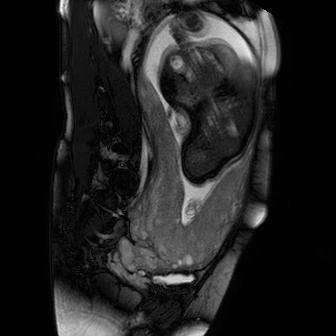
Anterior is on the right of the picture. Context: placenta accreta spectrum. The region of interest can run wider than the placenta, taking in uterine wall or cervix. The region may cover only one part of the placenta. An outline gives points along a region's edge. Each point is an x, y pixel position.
MRI of the pelvis in pregnancy, sagittal plane, balanced steady-state free precession.
The placental region of interest fills about 9% of the picture.
{"placental region of interest": "outline 141,73 138,94 153,155 147,191 130,221 133,241 146,266 197,269 210,264 230,230 245,190 252,143 241,164 225,175 203,211 183,229 179,222 183,184 178,150 161,102"}